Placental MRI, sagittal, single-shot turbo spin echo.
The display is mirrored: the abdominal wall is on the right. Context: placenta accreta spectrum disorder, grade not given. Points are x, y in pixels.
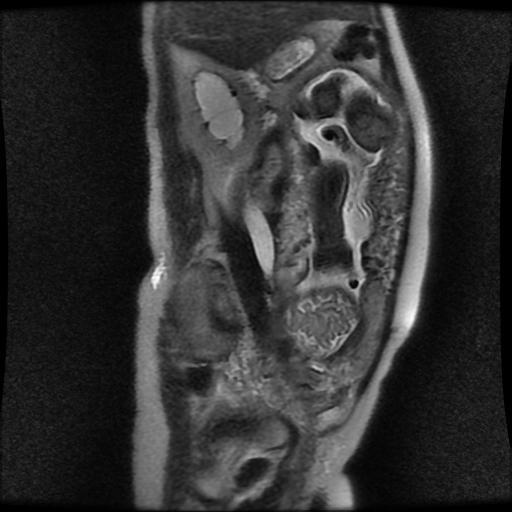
Position of the maternal bowel: (355, 42).
Position of the maternal kidney: (222, 113).
Position of the fetal limb: (327, 213).
Position of the iliopsoas muscle: (251, 285).
Position of the fetal brain: (333, 317).
Position of the placenta: (328, 385).